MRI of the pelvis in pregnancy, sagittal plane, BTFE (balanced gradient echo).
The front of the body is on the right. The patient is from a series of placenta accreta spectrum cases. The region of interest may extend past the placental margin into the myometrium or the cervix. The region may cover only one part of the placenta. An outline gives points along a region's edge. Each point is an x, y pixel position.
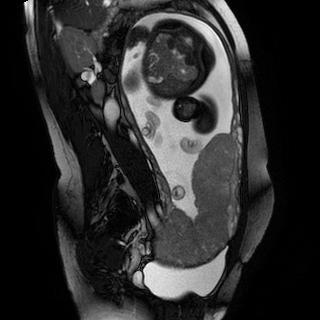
The region of interest for placenta accreta is at most about 35% as thick as it is long.
Position of the region of interest for placenta accreta: outline 221,134 204,147 193,167 200,208 194,224 170,207 153,228 155,260 170,265 209,262 233,235 238,219 240,147 232,136.